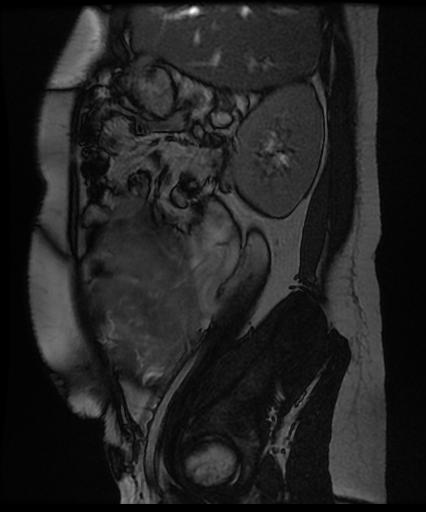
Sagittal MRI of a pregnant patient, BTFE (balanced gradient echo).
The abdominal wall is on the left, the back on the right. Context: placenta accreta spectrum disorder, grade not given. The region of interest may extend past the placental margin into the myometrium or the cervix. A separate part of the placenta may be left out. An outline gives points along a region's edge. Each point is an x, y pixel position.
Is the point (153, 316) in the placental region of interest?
Yes.
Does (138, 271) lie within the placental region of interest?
Yes, it is inside.
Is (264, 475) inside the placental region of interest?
No, it is outside.
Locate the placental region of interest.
Placental region of interest: outline 143,206 179,242 194,310 181,362 154,382 127,375 98,344 89,298 93,249 115,218.